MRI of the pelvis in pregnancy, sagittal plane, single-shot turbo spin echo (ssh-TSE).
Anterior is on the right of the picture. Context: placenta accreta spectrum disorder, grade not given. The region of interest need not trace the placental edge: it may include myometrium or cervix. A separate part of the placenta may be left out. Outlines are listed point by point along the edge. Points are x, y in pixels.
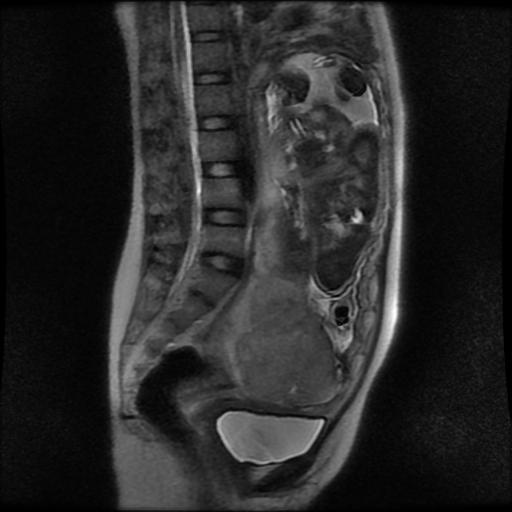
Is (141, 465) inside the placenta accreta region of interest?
No, it lies outside the region.
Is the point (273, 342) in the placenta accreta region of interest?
Yes.
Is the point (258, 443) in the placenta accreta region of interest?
No, it lies outside the region.
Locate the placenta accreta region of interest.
Placenta accreta region of interest: outline 260,206 239,289 211,324 206,348 216,373 178,391 189,418 230,404 300,411 337,393 332,351 306,299 306,277 297,285 278,274 269,219.